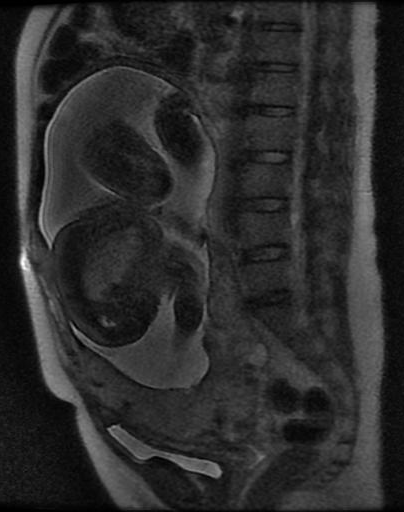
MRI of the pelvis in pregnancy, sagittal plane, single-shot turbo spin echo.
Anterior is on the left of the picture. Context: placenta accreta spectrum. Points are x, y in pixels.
Maternal bowel: (176, 55).
Maternal vertebral body: (269, 132) and (258, 227).
Fetal brain: (83, 235) and (133, 315).
Fetal limb: (187, 309).
Amniotic fluid: (155, 363).
Placenta: (148, 397).